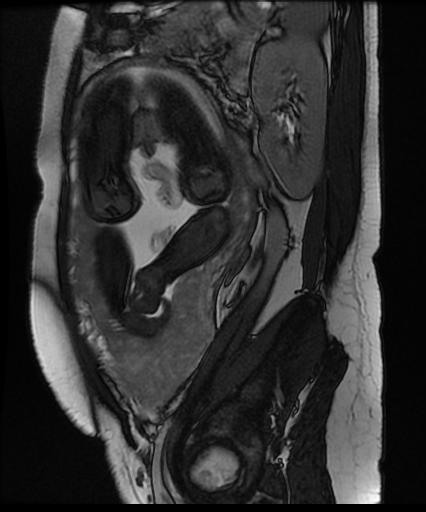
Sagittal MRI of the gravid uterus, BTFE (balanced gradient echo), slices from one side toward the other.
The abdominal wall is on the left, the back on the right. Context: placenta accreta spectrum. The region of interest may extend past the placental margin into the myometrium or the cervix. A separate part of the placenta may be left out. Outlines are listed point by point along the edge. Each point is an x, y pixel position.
Image 1: placenta accreta region of interest, outline (244, 173) (247, 223) (234, 256) (218, 277) (216, 326) (207, 344) (162, 403) (142, 408) (127, 403) (88, 343) (73, 296) (68, 257) (72, 178) (91, 229) (96, 279) (106, 311) (125, 332) (145, 337) (162, 332) (175, 281) (204, 269) (223, 249).
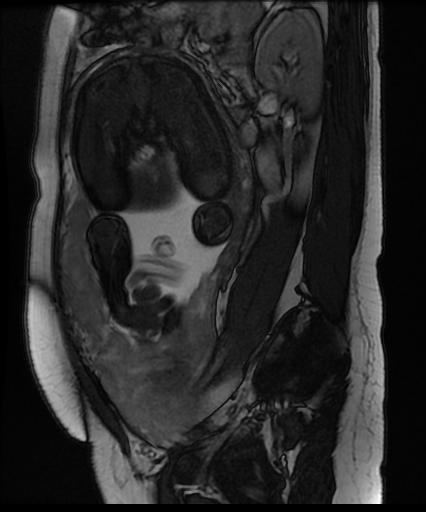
Image 2: region of interest, outline (76, 200) (83, 211) (97, 289) (119, 326) (158, 343) (173, 336) (190, 301) (212, 272) (213, 342) (163, 439) (138, 431) (123, 418) (72, 335) (64, 298) (62, 246) (64, 225).
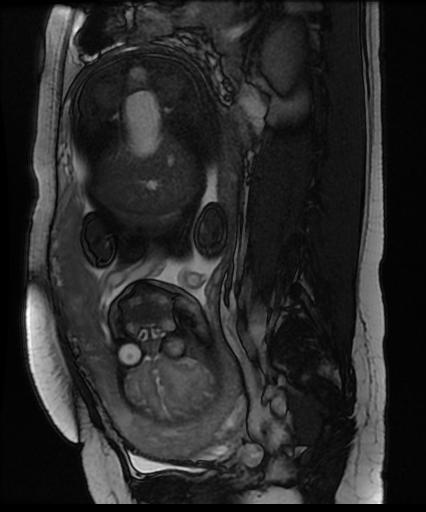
Image 3: region of interest, outline (67, 171) (75, 187) (75, 246) (97, 293) (104, 345) (120, 401) (144, 421) (170, 429) (205, 418) (221, 400) (223, 390) (219, 325) (238, 365) (244, 393) (241, 416) (216, 457) (156, 457) (125, 446) (88, 384) (72, 351) (50, 260) (53, 226).
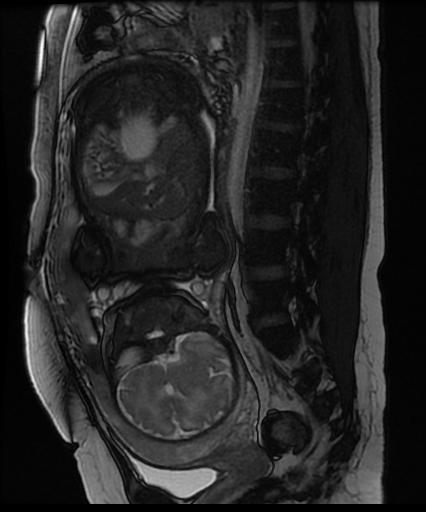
Image 4: region of interest, outline (65, 154) (75, 185) (77, 207) (68, 241) (68, 263) (84, 292) (107, 404) (126, 427) (141, 438) (158, 444) (179, 444) (220, 428) (235, 412) (238, 394) (249, 379) (256, 389) (253, 439) (269, 461) (265, 473) (246, 477) (211, 466) (155, 466) (131, 452) (93, 403) (45, 275) (45, 251) (58, 205) (59, 175).
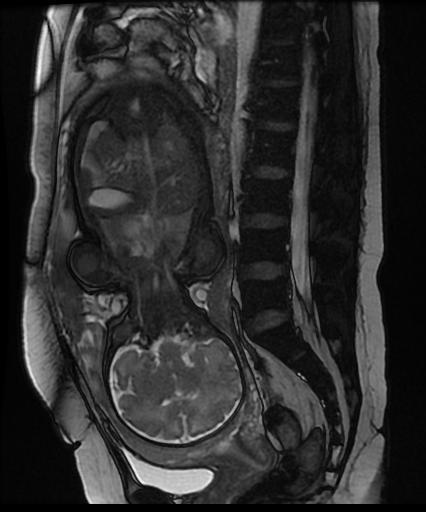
Image 5: region of interest, outline (65, 178) (72, 211) (64, 248) (68, 271) (83, 293) (87, 312) (102, 326) (97, 356) (110, 410) (127, 432) (140, 440) (184, 449) (228, 434) (250, 392) (258, 427) (271, 454) (270, 466) (259, 470) (157, 466) (140, 461) (114, 438) (77, 370) (50, 290) (45, 259) (57, 214) (54, 203).
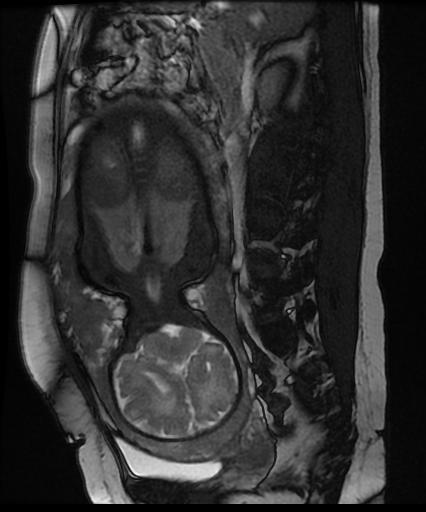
Image 6: region of interest, outline (67, 182) (73, 214) (76, 278) (93, 297) (119, 306) (119, 318) (107, 359) (107, 382) (116, 408) (139, 436) (158, 443) (186, 442) (226, 425) (240, 400) (244, 380) (247, 398) (268, 426) (270, 442) (266, 462) (233, 464) (214, 458) (187, 462) (156, 456) (118, 430) (64, 329) (54, 296) (50, 232) (58, 185).
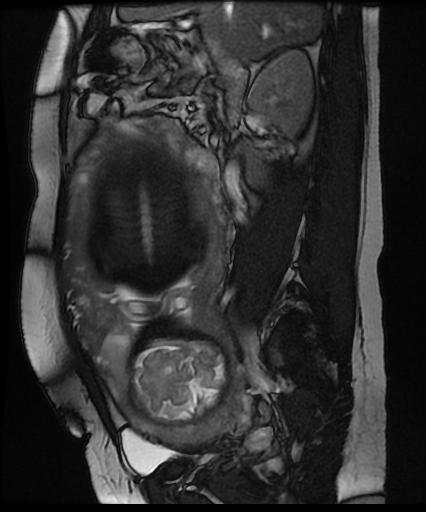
Image 7: region of interest, outline (205, 176) (213, 186) (228, 219) (230, 255) (216, 303) (243, 363) (248, 390) (248, 410) (242, 430) (226, 441) (195, 449) (181, 449) (136, 433) (125, 422) (105, 383) (93, 367) (73, 322) (67, 297) (68, 230) (74, 198) (82, 177) (90, 275) (102, 302) (124, 331) (131, 406) (151, 425) (162, 429) (188, 428) (223, 398) (227, 371) (225, 346) (219, 337) (205, 326) (196, 308) (198, 279) (210, 254).
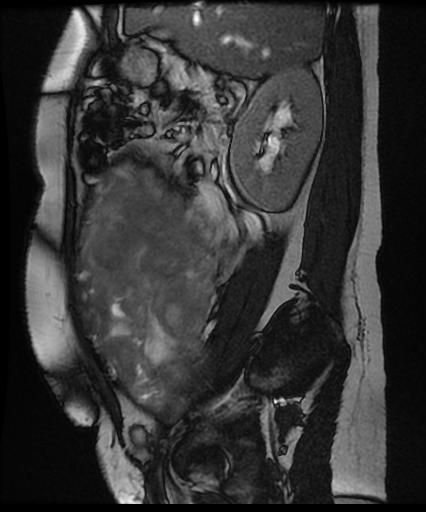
Image 8: region of interest, outline (111, 163) (147, 163) (221, 224) (205, 353) (191, 393) (174, 413) (156, 413) (123, 393) (103, 365) (78, 303) (84, 219).
The region is largest on image 8.